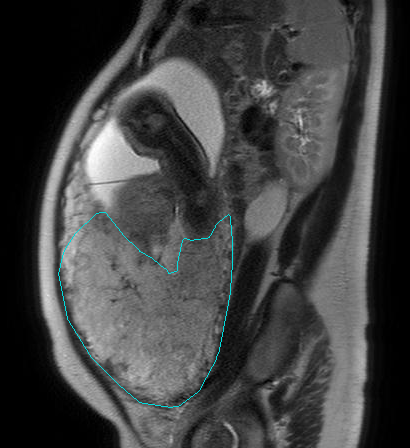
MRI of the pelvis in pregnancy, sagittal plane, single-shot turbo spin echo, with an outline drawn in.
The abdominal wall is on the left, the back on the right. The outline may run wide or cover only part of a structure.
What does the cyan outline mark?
The placental region of interest. It takes up about 12% of the picture's area. It spans about 45% of the picture's height.